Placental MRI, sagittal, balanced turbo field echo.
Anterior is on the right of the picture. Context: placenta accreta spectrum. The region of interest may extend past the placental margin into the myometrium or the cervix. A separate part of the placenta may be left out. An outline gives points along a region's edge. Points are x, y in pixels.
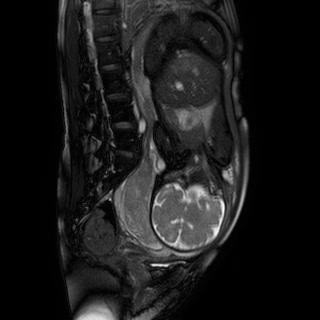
{"placental region of interest": "outline 149,22 137,33 132,48 132,80 145,121 142,163 115,190 116,210 127,240 120,242 119,251 132,259 166,258 172,254 156,239 147,216 146,199 152,182 147,157 152,107 141,71 140,54 151,24"}
The region takes up about 4% of the picture's area.